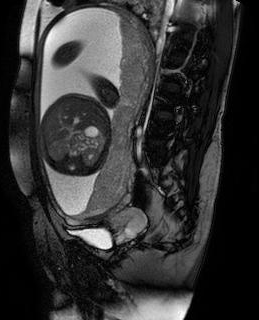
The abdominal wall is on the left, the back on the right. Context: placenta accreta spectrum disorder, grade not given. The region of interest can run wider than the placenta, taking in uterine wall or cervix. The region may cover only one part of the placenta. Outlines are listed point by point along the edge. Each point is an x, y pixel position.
MRI of the pelvis in pregnancy, sagittal plane, balanced SSFP.
Position of the region of interest for placenta accreta: outline (127, 11) (145, 26) (153, 51) (148, 88) (134, 132) (131, 189) (127, 198) (129, 206) (144, 213) (144, 224) (129, 231) (115, 230) (104, 224) (70, 224) (66, 221) (67, 218) (82, 215) (86, 210) (96, 181) (108, 162) (112, 149) (113, 123) (123, 94) (121, 14).
From top to bottom the region covers roughly 70% of the picture.